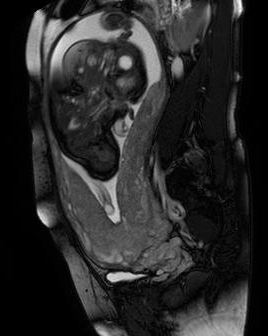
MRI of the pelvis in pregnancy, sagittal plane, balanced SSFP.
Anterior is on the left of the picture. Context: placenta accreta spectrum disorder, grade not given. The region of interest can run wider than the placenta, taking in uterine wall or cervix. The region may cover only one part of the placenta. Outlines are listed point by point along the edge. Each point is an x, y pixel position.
Measurements: The placental region of interest takes up about 11% of the picture's area.
Position of the placental region of interest: outline (165, 73) (168, 94) (147, 151) (147, 173) (168, 233) (155, 250) (132, 267) (106, 268) (87, 255) (65, 217) (50, 139) (69, 170) (116, 225) (121, 221) (118, 181) (125, 144) (147, 92).